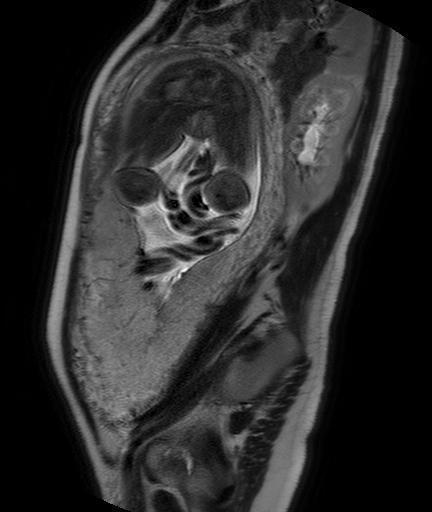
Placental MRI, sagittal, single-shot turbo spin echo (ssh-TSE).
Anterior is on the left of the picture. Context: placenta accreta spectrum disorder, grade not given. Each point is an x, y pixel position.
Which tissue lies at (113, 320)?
Placenta.
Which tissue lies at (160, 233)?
Amniotic fluid.
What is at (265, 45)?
Maternal bowel.
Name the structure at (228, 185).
Fetal limb.
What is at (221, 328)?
Iliopsoas muscle.